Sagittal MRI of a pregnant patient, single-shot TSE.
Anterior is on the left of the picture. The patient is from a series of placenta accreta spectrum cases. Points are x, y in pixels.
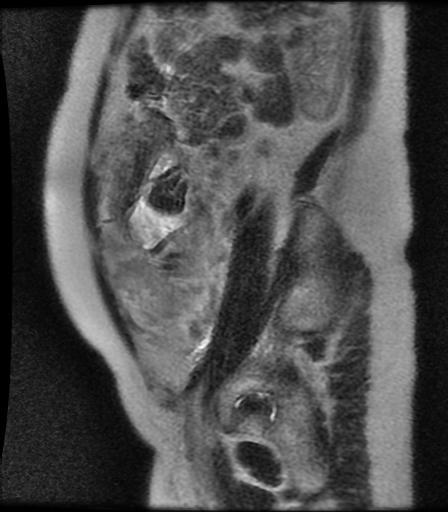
Maternal bowel: (276, 105).
Subcutaneous fat: (377, 150), (79, 286) and (385, 406).
Placenta: (144, 269).
Hip bone: (294, 416).
Femoral head: (259, 459).